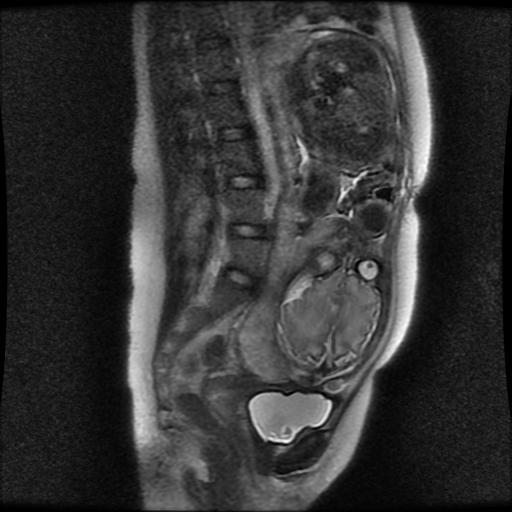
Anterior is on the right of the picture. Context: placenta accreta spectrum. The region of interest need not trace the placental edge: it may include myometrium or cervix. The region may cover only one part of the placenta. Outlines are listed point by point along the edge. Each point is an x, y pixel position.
MRI of the pelvis in pregnancy, sagittal plane, single-shot TSE.
{"placenta accreta region of interest": "outline 302,30 267,43 259,59 262,96 281,163 282,188 276,208 272,253 262,289 241,312 230,332 231,353 238,370 225,369 206,376 203,398 215,413 227,418 249,392 262,387 293,387 274,344 273,308 298,239 299,156 284,117 282,90 287,66 309,35"}
At its thickest the region measures about 10% of its long extent. From top to bottom the region covers roughly 75% of the picture.